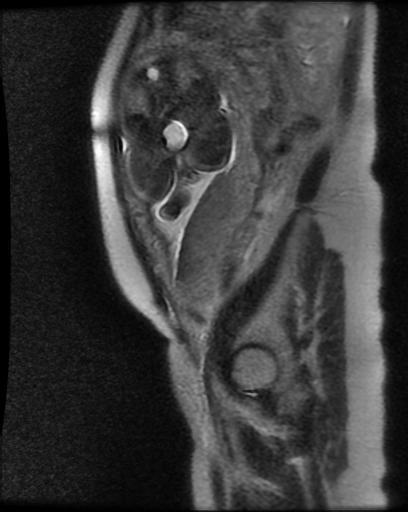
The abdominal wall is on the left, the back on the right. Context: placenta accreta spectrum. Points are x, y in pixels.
Sagittal MRI of the gravid uterus, single-shot fast spin echo.
{"subcutaneous fat": "(345, 221), (362, 316) and (364, 427)", "hip bone": "(242, 305) and (267, 399)"}